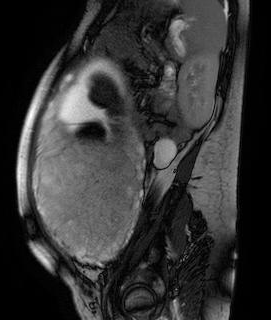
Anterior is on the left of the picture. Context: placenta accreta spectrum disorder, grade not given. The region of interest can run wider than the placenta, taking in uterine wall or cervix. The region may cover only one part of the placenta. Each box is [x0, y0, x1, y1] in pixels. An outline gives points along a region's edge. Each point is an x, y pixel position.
MRI of the pelvis in pregnancy, sagittal plane, balanced SSFP, slices from one side toward the other.
Image 1: placental region of interest, box [33, 137, 145, 264].
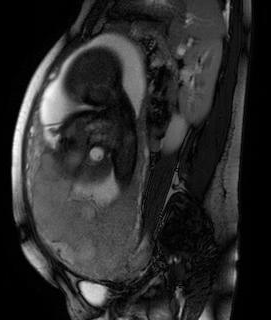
Image 2: region of interest, outline 147,147 141,229 125,268 110,279 75,274 50,252 33,223 28,198 39,157 44,149 52,156 52,168 69,186 73,201 93,200 107,213 126,194.
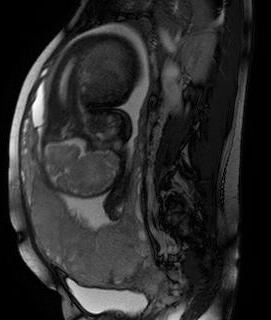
Image 3: region of interest, outline 138,164 144,179 149,246 146,258 133,283 125,288 81,285 49,262 36,245 28,207 31,183 38,174 79,227 95,232 120,221.
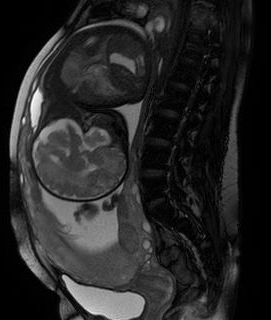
Image 4: region of interest, outline 133,148 139,150 140,188 156,241 157,259 173,281 166,300 134,289 105,288 74,280 48,261 34,232 33,214 38,203 77,255 100,255 121,245 119,197 130,177.
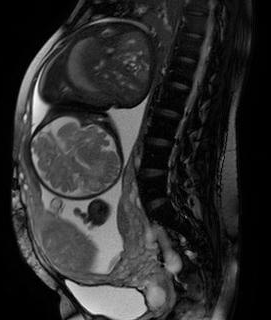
Image 5: region of interest, outline 57,222 72,225 93,246 93,261 87,272 109,275 110,282 82,284 62,276 49,265 42,256 36,239 43,227.
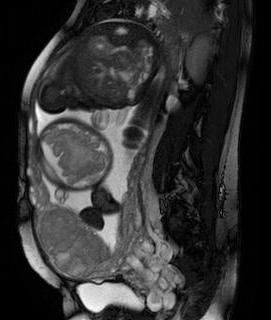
Image 6: region of interest, box [35, 208, 110, 278].
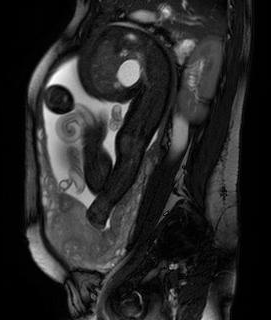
Image 7: region of interest, outline 138,184 142,184 138,211 130,229 127,249 117,265 102,274 87,268 74,268 65,261 47,238 44,223 44,218 58,195 66,195 79,201 85,208 88,225 101,232 112,227 113,214 119,203.
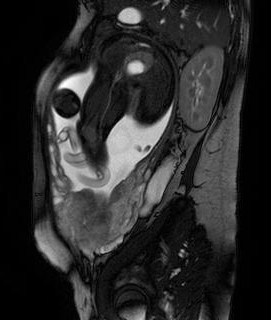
Image 8: region of interest, box [56, 182, 133, 252].
The region is largest on image 1.